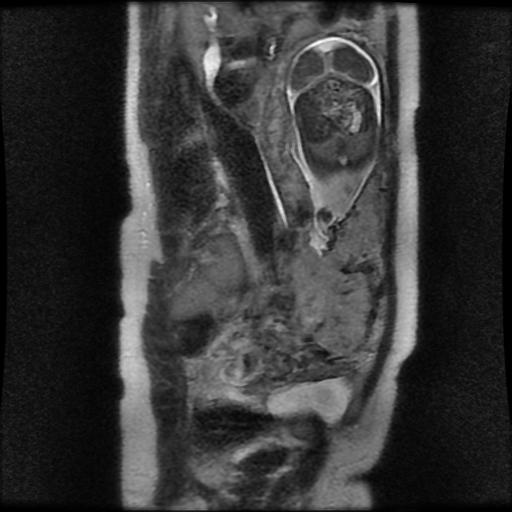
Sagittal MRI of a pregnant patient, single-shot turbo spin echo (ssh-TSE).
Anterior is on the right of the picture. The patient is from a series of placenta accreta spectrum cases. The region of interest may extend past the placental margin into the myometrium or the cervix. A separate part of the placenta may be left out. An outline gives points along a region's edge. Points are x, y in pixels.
- From top to bottom the placental region of interest covers roughly 60% of the picture.
- At its thickest the region measures about 40% of its long extent.
Placental region of interest: outline 285,74 274,75 259,134 291,220 270,269 212,348 221,382 247,394 370,368 385,327 382,167 319,254 310,238 306,180 290,143.